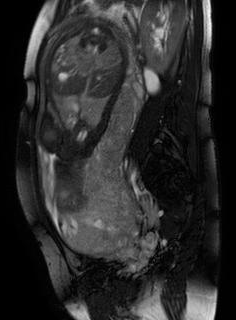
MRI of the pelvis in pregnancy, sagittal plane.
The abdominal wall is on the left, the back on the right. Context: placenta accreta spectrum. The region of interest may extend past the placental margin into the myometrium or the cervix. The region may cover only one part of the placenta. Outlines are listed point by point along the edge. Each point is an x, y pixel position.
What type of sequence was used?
BTFE (balanced gradient echo).
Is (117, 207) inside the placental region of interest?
Yes, it is inside.
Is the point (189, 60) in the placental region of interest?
No, it is outside.
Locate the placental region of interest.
Placental region of interest: outline 136,63 142,74 144,97 126,147 123,170 139,209 137,246 133,260 110,261 66,245 59,217 80,216 88,208 87,169.